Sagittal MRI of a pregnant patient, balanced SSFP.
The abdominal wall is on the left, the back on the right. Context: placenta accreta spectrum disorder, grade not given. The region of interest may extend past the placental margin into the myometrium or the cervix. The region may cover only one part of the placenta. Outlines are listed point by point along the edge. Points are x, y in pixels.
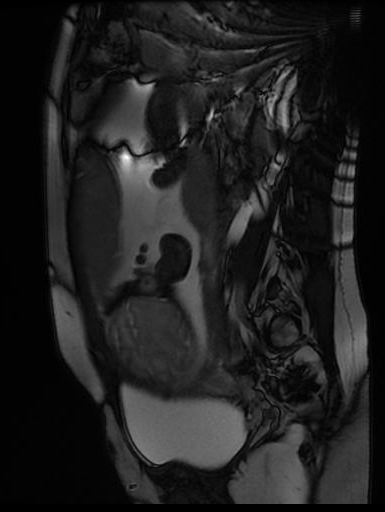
From top to bottom the region of interest for placenta accreta covers roughly 30% of the picture.
Position of the region of interest for placenta accreta: outline 86,143 98,152 119,199 116,263 106,287 93,299 73,262 69,238 76,168.